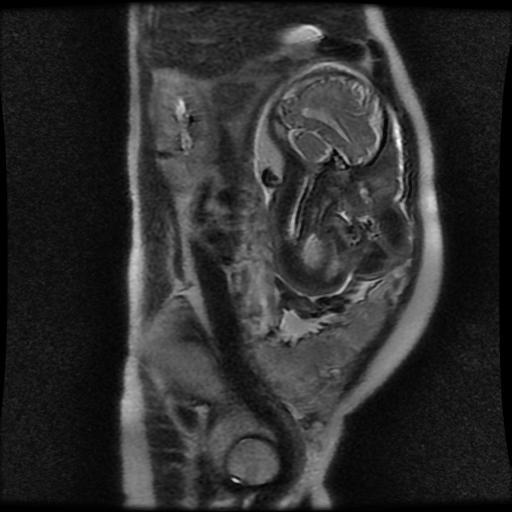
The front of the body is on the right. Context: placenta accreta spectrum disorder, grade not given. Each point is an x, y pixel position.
Placental MRI, sagittal, single-shot fast spin echo.
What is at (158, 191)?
Paraspinal muscle.
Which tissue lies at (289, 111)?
Fetal brain.
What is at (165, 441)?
Gluteal muscle.
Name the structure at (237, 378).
Iliopsoas muscle.
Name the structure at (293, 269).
Fetal trunk.